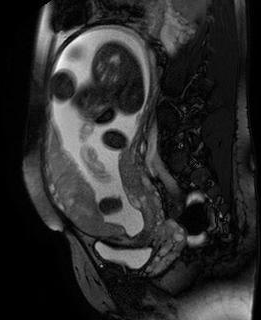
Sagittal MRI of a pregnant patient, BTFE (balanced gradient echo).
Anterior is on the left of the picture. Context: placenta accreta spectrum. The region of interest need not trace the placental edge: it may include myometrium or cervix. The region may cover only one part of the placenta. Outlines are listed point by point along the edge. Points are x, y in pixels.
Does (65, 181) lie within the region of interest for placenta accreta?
Yes, it lies within the region.
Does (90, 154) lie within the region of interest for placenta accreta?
No.
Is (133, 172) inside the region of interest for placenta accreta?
Yes.
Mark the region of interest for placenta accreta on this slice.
Region of interest for placenta accreta: outline 50,120 60,151 69,163 76,166 80,180 90,186 92,199 102,221 119,225 127,235 135,235 142,230 144,216 126,194 119,169 119,155 144,132 147,142 145,164 157,192 162,215 183,229 183,246 168,252 149,245 136,248 121,246 106,242 73,224 55,203 47,183 43,152.